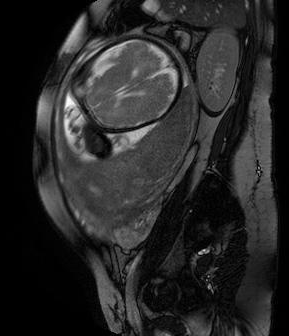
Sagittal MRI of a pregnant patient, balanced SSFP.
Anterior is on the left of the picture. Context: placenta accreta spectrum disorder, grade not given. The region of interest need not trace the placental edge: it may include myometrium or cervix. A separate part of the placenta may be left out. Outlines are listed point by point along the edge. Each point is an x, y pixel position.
Placental region of interest: outline 192,85 198,100 198,126 158,201 133,220 112,227 91,223 66,186 66,149 89,163 126,152 149,134 175,106 183,90.
Measurements: The region spans about 40% of the picture's height. It takes up about 9% of the picture's area.